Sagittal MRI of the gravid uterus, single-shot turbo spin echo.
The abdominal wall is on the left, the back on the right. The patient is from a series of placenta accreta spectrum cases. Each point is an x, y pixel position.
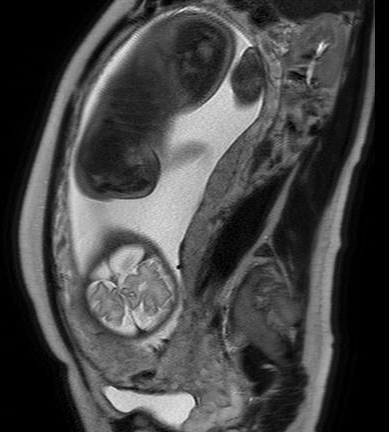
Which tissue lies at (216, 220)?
Placenta.
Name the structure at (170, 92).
Fetal trunk.
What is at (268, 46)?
Maternal bowel.
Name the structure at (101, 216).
Amniotic fluid.
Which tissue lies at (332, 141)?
Paraspinal muscle.